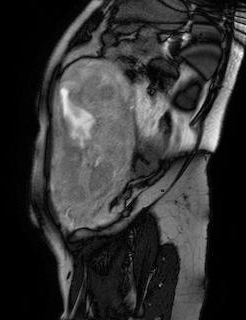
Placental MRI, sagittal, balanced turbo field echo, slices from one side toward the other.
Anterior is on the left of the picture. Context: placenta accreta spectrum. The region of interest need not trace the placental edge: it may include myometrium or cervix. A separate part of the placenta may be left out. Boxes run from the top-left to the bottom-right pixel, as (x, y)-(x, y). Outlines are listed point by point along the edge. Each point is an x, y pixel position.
Image 1: region of interest for placenta accreta, box (49, 57)-(135, 230).
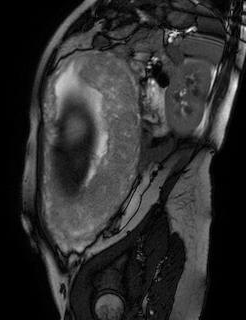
Image 2: region of interest, outline (81, 50) (112, 52) (124, 59) (136, 73) (140, 104) (138, 175) (112, 223) (83, 252) (66, 255) (59, 249) (44, 221) (41, 190) (43, 125) (48, 122) (51, 132) (51, 176) (58, 190) (70, 201) (82, 197) (103, 165) (109, 148) (102, 92) (83, 82) (76, 69).
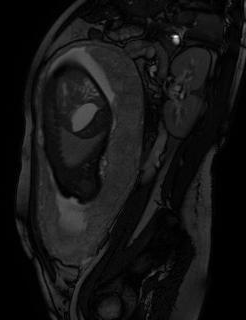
Image 3: region of interest, outline (97, 43) (118, 45) (136, 68) (143, 88) (142, 143) (132, 189) (93, 259) (88, 265) (79, 266) (63, 262) (44, 248) (36, 212) (39, 149) (54, 197) (55, 227) (58, 235) (61, 238) (73, 238) (88, 227) (90, 209) (105, 180) (108, 149) (116, 128) (115, 89) (104, 64) (85, 50) (88, 45).
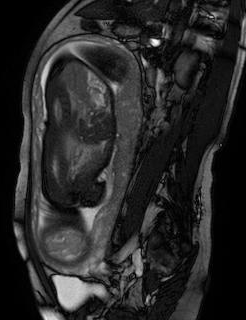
Image 4: region of interest, outline (110, 42) (120, 42) (131, 53) (138, 66) (141, 117) (133, 172) (105, 249) (103, 267) (96, 276) (83, 276) (78, 274) (90, 257) (95, 215) (113, 194) (113, 164) (119, 147) (120, 93) (129, 74) (130, 61) (121, 52) (109, 48).
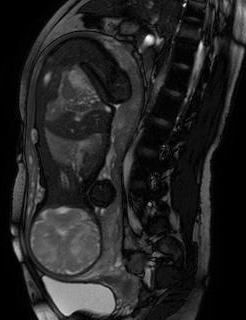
Image 5: region of interest, outline (106, 38) (116, 40) (127, 50) (140, 70) (143, 88) (143, 104) (138, 124) (123, 156) (122, 262) (126, 271) (139, 281) (136, 297) (126, 305) (110, 285) (81, 280) (97, 262) (105, 245) (104, 214) (115, 202) (118, 193) (113, 175) (117, 158) (116, 128) (120, 109) (133, 96) (133, 82) (118, 56) (103, 42).
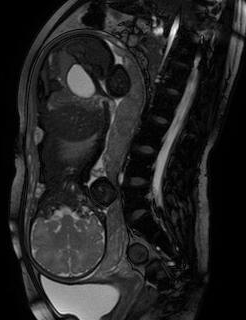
Image 6: region of interest, outline (112, 37) (118, 38) (131, 54) (143, 80) (144, 99) (141, 113) (117, 175) (122, 217) (128, 234) (127, 255) (131, 267) (142, 276) (141, 286) (136, 293) (124, 282) (84, 282) (94, 275) (106, 255) (108, 213) (119, 198) (106, 172) (104, 160) (113, 120) (131, 88) (131, 75) (125, 58) (116, 52).
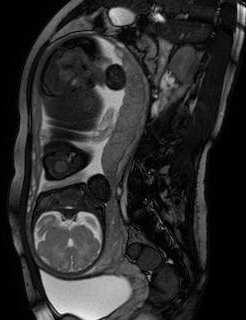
Image 7: region of interest, outline (127, 47) (137, 61) (146, 80) (148, 93) (147, 113) (140, 137) (123, 179) (116, 188) (120, 215) (127, 231) (124, 255) (115, 267) (95, 274) (107, 246) (107, 207) (111, 199) (111, 186) (103, 167) (102, 158) (106, 145) (117, 127) (120, 118) (119, 109) (123, 104) (127, 88) (128, 79) (124, 62).
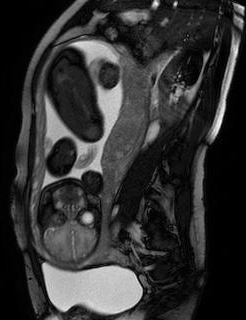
Image 8: region of interest, outline (125, 49) (138, 64) (145, 78) (146, 125) (141, 144) (123, 178) (111, 213) (110, 232) (113, 244) (108, 254) (99, 262) (83, 266) (99, 245) (101, 237) (101, 197) (106, 183) (101, 160) (122, 109) (125, 71) (121, 56).
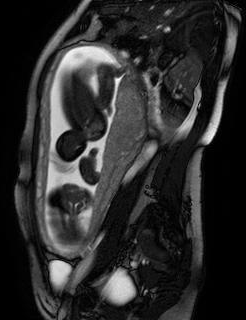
Image 9: region of interest, outline (130, 70) (141, 72) (146, 88) (145, 135) (87, 247) (84, 239) (90, 228) (109, 133) (118, 112) (116, 98) (124, 75).